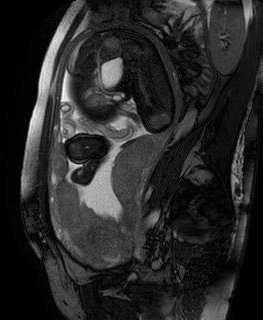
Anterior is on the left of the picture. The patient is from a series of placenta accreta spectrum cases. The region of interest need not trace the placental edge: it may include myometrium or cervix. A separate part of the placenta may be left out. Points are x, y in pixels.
MRI of the pelvis in pregnancy, sagittal plane.
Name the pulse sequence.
BTFE (balanced gradient echo).
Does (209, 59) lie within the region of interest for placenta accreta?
No, it lies outside the region.
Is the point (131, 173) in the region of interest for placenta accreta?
Yes, it lies within the region.